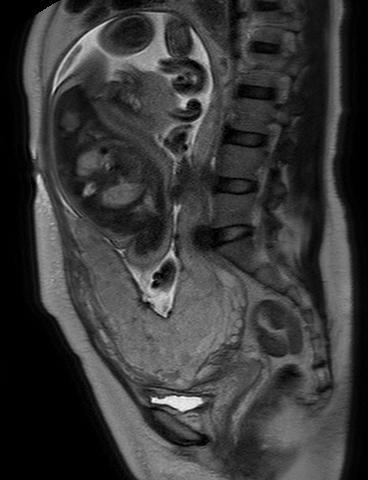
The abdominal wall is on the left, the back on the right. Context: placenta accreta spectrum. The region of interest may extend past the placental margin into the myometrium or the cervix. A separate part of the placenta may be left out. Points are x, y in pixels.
MRI of the pelvis in pregnancy, sagittal plane.
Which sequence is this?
Single-shot TSE.
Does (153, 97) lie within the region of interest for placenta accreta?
No, it lies outside the region.
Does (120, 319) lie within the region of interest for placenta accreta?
Yes.
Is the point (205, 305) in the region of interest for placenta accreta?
Yes.